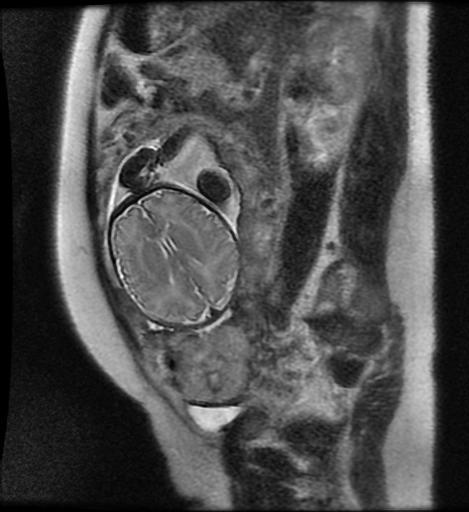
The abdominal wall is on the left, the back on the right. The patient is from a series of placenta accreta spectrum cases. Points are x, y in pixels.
Sagittal MRI of the gravid uterus, single-shot fast spin echo.
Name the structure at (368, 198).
Paraspinal muscle.
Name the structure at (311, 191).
Iliopsoas muscle.
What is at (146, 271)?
Fetal brain.
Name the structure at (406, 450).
Subcutaneous fat.